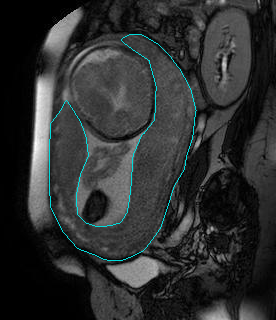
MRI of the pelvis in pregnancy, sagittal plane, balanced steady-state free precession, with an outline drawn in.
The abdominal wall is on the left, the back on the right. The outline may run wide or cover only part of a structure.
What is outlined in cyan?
The placental region of interest. It spans about 70% of the picture's height.